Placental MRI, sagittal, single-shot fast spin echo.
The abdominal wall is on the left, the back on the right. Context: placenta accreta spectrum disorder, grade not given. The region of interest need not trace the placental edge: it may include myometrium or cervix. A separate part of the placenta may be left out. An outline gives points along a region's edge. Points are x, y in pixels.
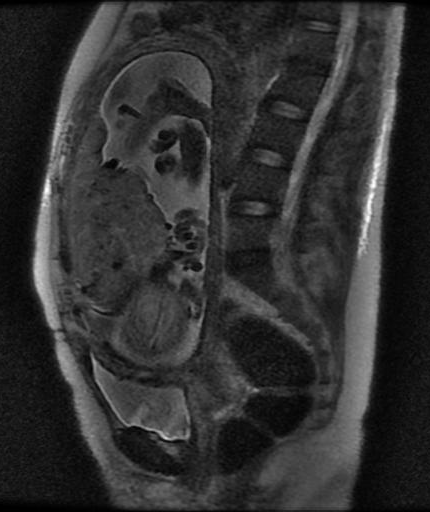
- The placental region of interest takes up about 6% of the picture's area.
Position of the placental region of interest: outline (97, 165) (137, 170) (172, 233) (167, 258) (117, 314) (93, 310) (69, 291) (60, 258) (63, 183) (70, 171).